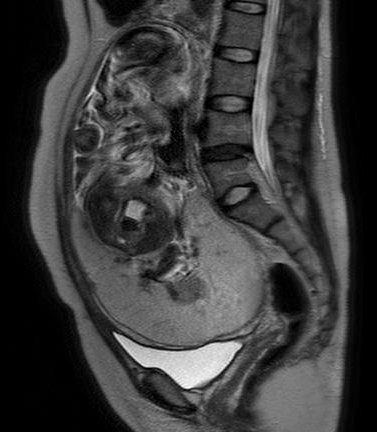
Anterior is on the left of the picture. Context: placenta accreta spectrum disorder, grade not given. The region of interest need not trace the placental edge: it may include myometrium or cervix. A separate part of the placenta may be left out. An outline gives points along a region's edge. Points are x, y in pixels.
Placental MRI, sagittal, single-shot fast spin echo.
{"region of interest for placenta accreta": "outline 198,191 259,245 280,329 254,338 240,334 189,347 153,347 99,308 71,252 71,213 76,207 99,246 135,261 140,276 161,282 187,279 197,266 199,244 183,210 188,195"}
From top to bottom the region covers roughly 35% of the picture. It takes up about 11% of the picture's area.